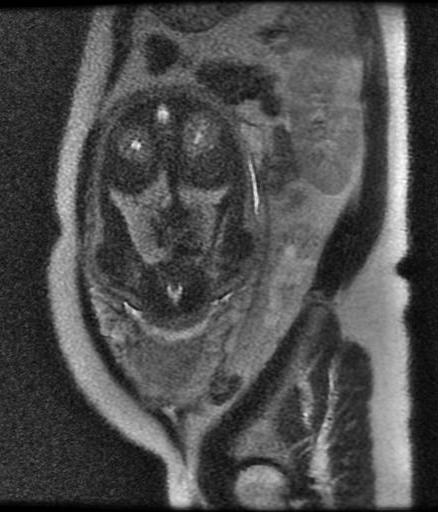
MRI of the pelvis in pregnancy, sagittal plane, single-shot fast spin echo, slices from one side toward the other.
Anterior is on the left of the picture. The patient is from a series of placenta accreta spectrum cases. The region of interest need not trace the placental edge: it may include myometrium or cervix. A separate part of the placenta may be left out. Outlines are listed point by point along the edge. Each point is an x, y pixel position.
Image 1: placenta accreta region of interest, outline 130,315 147,335 163,343 205,331 208,374 186,403 161,404 120,362 116,331.
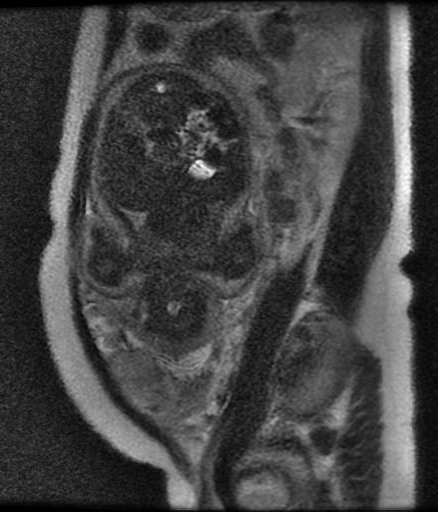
Image 2: region of interest, outline 78,288 84,289 108,312 128,348 146,351 164,368 179,376 208,368 218,350 213,394 181,423 158,419 135,404 112,373 100,349.
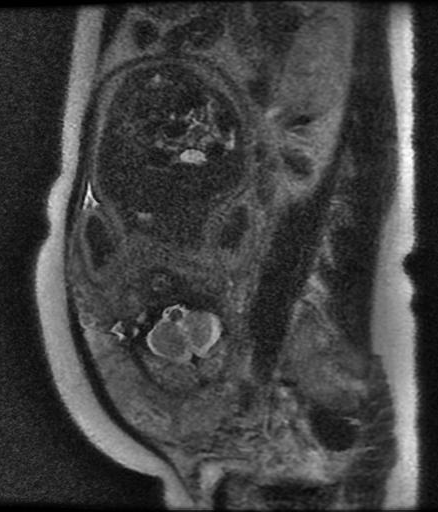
Image 3: region of interest, outline 76,239 78,261 105,298 116,336 142,370 168,393 209,395 243,363 262,386 266,405 269,426 260,450 239,453 191,448 121,412 89,358 70,296.
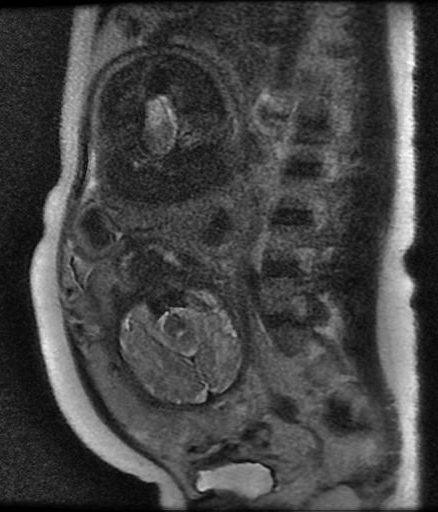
Image 4: region of interest, outline 61,247 106,358 143,407 170,413 219,406 256,370 266,417 248,450 218,468 204,470 163,460 121,430 85,376 71,345 62,310.
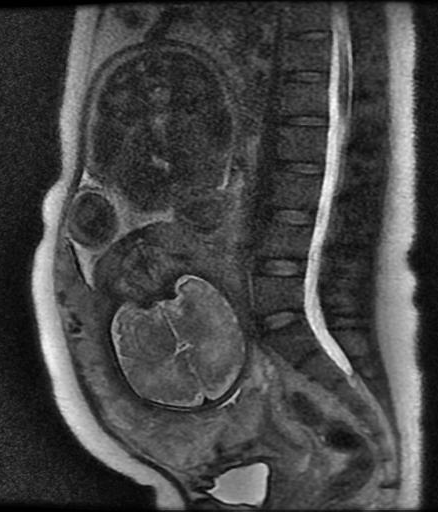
Image 5: region of interest, outline 66,237 91,293 115,376 136,404 163,414 219,414 244,387 260,346 283,384 282,410 307,436 307,459 294,471 265,455 209,471 185,471 140,451 113,428 75,362 58,297 57,271.
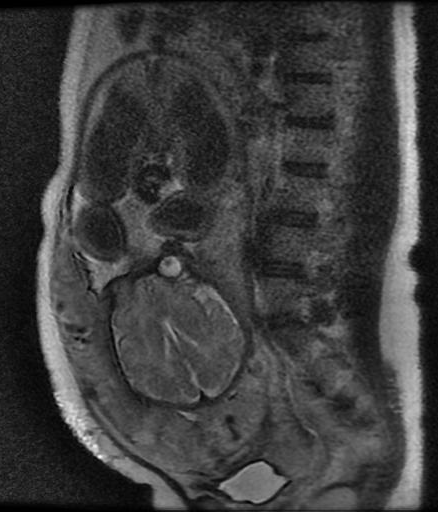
Image 6: region of interest, outline 61,243 90,285 99,309 101,342 115,381 153,410 189,414 213,409 236,385 248,362 250,318 274,374 266,437 257,455 243,468 213,475 161,467 123,436 93,402 76,373 57,321 54,280.
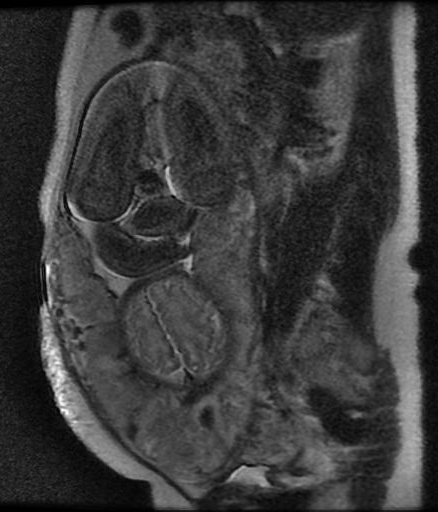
Image 7: region of interest, outline 246,191 254,216 256,373 233,457 212,479 185,477 135,442 72,348 57,297 55,216 62,203 88,243 92,275 110,301 122,366 155,394 194,402 229,370 235,328 195,265 196,223 208,204.
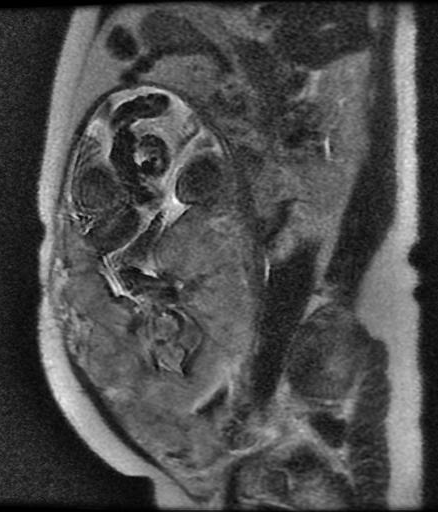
Image 8: region of interest, outline 230,164 253,247 253,325 215,438 207,453 187,460 165,454 130,427 72,353 56,299 54,245 62,211 89,247 101,278 134,313 152,358 181,373 199,345 198,331 182,302 182,283 161,269 163,252 174,231 210,205.
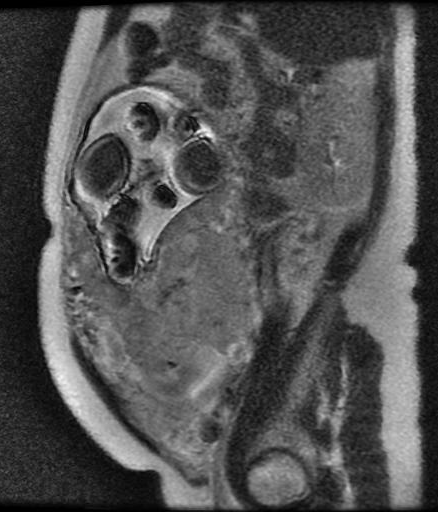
Image 9: region of interest, outline 229,182 242,182 258,313 197,427 153,435 111,394 80,346 62,235 68,201 95,241 106,274 126,288 142,276 187,207.
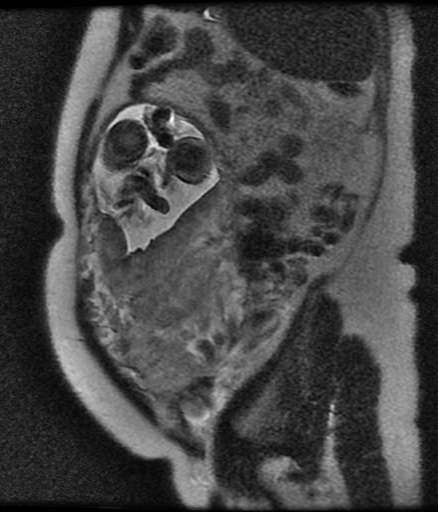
Image 10: region of interest, outline 226,170 238,196 235,252 251,294 248,319 210,371 174,392 155,391 114,363 85,302 82,212 91,195 97,215 120,235 120,256 133,255 211,194.